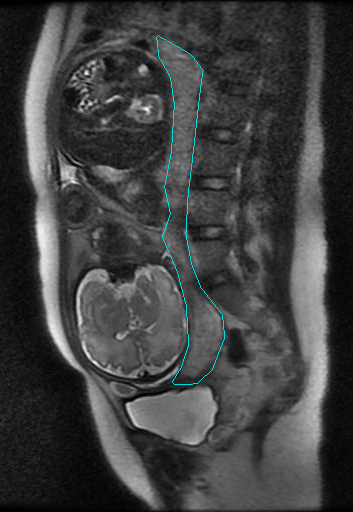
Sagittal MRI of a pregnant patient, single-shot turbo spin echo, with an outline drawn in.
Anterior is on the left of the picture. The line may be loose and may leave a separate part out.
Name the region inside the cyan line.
The placental region of interest. It takes up about 4% of the picture's area.